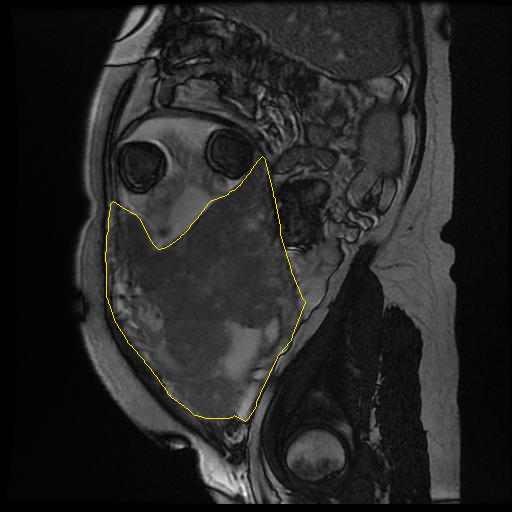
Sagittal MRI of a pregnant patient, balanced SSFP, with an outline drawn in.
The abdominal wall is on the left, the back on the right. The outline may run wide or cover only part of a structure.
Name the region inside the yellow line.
The region of interest for placenta accreta. It fills about 12% of the picture. It spans about 50% of the picture's height.